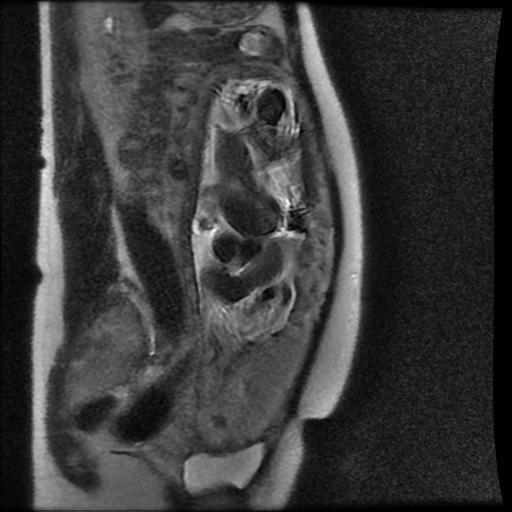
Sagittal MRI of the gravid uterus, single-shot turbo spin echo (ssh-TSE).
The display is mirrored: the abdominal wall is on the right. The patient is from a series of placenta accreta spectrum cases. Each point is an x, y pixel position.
{"iliopsoas muscle": "(155, 262)", "gluteal muscle": "(87, 296)", "placenta": "(262, 369)", "maternal bladder": "(230, 470)"}